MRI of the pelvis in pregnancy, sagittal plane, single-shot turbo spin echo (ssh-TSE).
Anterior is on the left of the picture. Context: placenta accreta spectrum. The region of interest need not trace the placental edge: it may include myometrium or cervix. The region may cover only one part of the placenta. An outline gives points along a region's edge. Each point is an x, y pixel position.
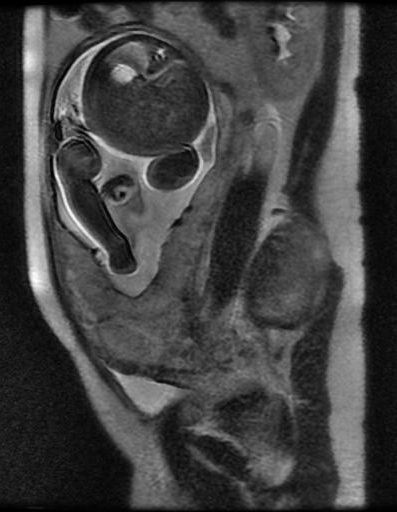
The placenta accreta region of interest fills about 9% of the picture. It spans about 40% of the picture's height.
Placenta accreta region of interest: outline 227,163 231,171 193,258 193,289 202,312 238,326 250,352 247,368 152,376 104,359 81,337 62,295 54,217 126,297 137,298 158,271 170,224 212,171.